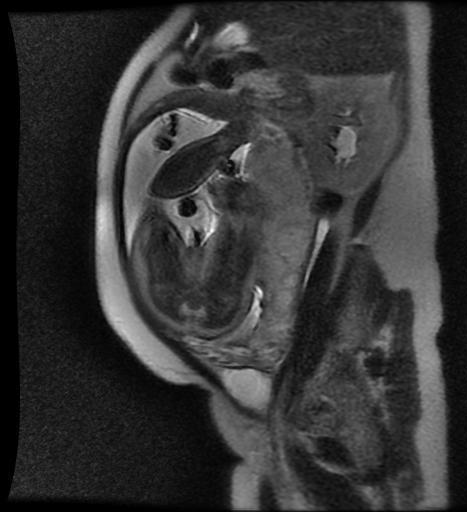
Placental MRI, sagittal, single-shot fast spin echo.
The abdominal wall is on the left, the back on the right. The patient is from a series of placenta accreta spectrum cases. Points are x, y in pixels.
Maternal bowel: (219, 72).
Placenta: (298, 166) and (279, 249).
Fetal limb: (180, 173).
Maternal kidney: (351, 177).
Fetal trunk: (197, 267).
Hip bone: (354, 329).
Gluteal muscle: (395, 456).